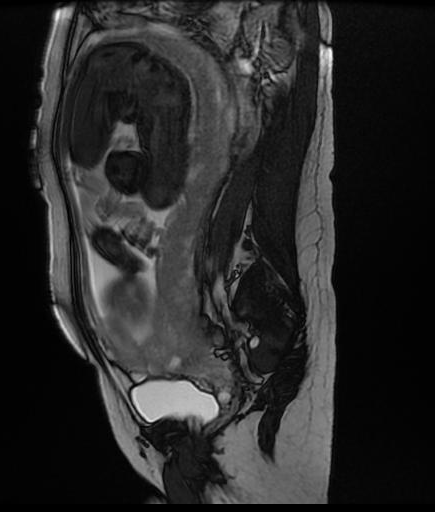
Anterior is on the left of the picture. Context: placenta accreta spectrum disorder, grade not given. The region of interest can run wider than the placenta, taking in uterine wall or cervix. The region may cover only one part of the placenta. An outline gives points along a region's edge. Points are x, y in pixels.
Placental MRI, sagittal, balanced turbo field echo.
From top to bottom the placental region of interest covers roughly 70% of the picture.
Placental region of interest: outline (150, 21) (170, 24) (189, 35) (220, 64) (234, 87) (238, 125) (229, 144) (231, 167) (209, 215) (202, 249) (203, 322) (210, 345) (181, 377) (144, 377) (139, 382) (104, 356) (91, 327) (104, 318) (119, 326) (136, 346) (157, 333) (153, 321) (165, 222) (188, 198) (198, 121) (198, 102) (187, 71) (154, 47) (107, 36).